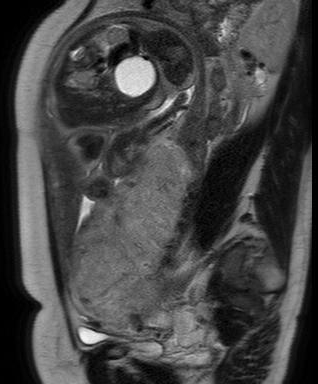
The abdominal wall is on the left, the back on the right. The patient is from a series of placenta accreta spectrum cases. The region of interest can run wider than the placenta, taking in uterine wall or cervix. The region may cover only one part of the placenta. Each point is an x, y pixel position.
Placental MRI, sagittal.
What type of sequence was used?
Single-shot turbo spin echo (ssh-TSE).
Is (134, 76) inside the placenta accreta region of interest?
No, it is outside.
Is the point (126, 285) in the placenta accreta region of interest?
Yes, it lies within the region.
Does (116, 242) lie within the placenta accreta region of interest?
Yes, it is inside.